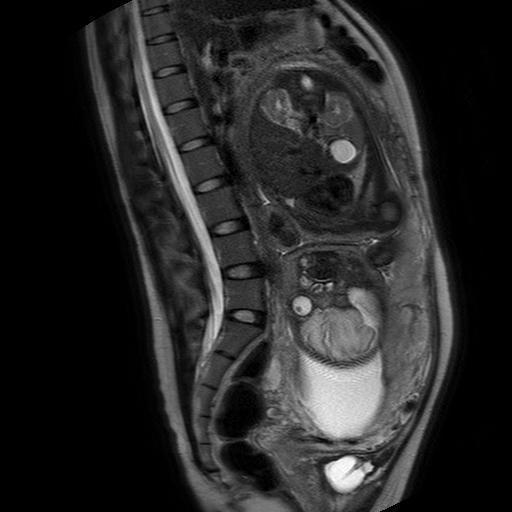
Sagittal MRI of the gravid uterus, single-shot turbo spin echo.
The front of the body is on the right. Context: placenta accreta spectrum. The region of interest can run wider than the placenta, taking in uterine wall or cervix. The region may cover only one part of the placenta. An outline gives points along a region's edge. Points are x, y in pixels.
Measurements: From top to bottom the placenta accreta region of interest covers roughly 40% of the picture.
Position of the placenta accreta region of interest: outline 408,214 386,315 385,401 373,427 418,400 430,369 425,250.